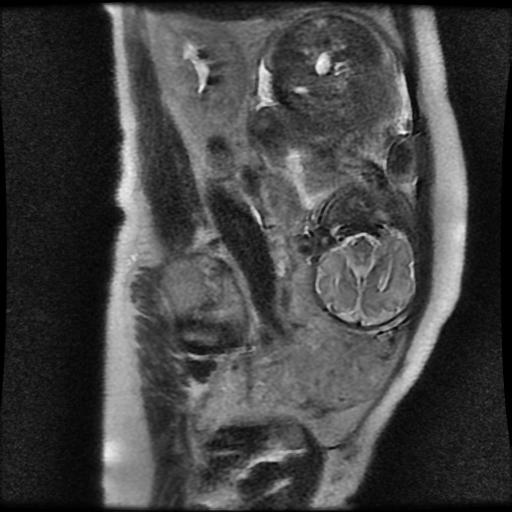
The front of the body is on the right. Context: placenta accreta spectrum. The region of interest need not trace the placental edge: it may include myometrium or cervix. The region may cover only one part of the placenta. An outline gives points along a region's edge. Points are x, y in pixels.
Sagittal MRI of the gravid uterus, single-shot fast spin echo.
Placental region of interest: outline 268,169 263,179 265,227 278,270 278,307 291,332 271,365 271,382 300,406 355,406 369,399 382,383 398,344 398,329 355,337 337,332 319,318 310,301 301,260 294,252 298,201 288,185.
Measurements: From top to bottom the region covers roughly 45% of the picture.